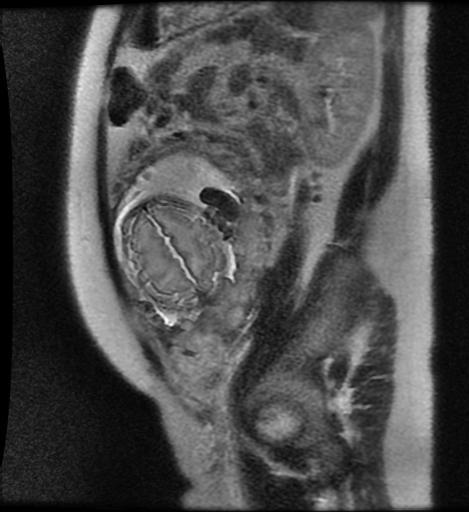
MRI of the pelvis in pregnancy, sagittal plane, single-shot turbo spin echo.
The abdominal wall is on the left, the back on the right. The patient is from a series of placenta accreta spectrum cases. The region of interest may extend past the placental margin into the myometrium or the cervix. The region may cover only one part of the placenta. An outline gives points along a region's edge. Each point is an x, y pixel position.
Position of the placental region of interest: outline 248,198 256,209 267,249 256,289 213,388 179,381 138,302 152,308 168,328 176,319 204,323 204,304 221,287 234,283 240,219.
At its thickest the region measures about 30% of its long extent. It takes up about 3% of the picture's area.